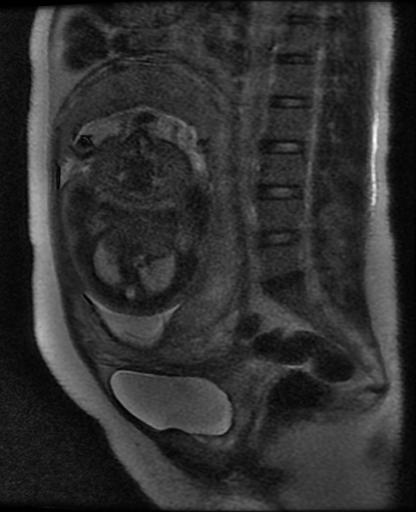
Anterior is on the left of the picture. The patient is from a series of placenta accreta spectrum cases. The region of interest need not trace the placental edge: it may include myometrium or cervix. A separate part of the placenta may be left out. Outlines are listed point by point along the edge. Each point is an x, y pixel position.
Sagittal MRI of the gravid uterus, single-shot turbo spin echo (ssh-TSE).
Placenta accreta region of interest: outline (139, 57) (173, 57) (207, 77) (232, 104) (246, 299) (227, 359) (212, 366) (151, 366) (204, 285) (212, 260) (214, 181) (195, 131) (182, 118) (127, 103) (79, 124) (57, 161) (53, 125) (72, 88) (100, 66).
From top to bottom the region covers roughly 60% of the picture. It is at most about 20% as thick as it is long.